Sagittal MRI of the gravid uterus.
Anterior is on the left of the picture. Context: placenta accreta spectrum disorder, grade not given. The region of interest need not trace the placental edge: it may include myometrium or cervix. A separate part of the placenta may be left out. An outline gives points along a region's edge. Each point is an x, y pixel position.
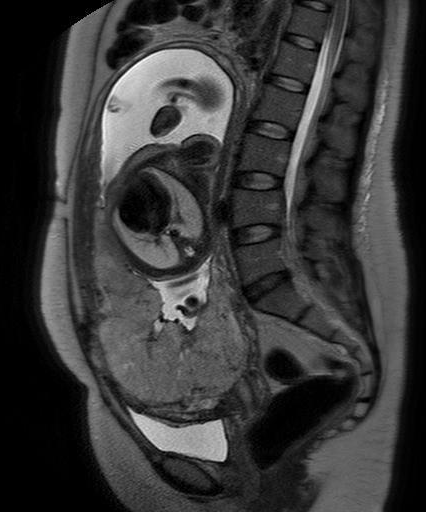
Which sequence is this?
Single-shot turbo spin echo.
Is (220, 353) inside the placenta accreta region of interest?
Yes, it is inside.
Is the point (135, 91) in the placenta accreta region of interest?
No.
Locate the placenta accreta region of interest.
Placenta accreta region of interest: outline 76,158 123,262 159,299 162,311 147,328 149,337 167,323 194,329 224,242 227,268 252,313 255,367 269,389 263,408 242,428 228,426 223,415 167,423 134,410 97,361 74,266.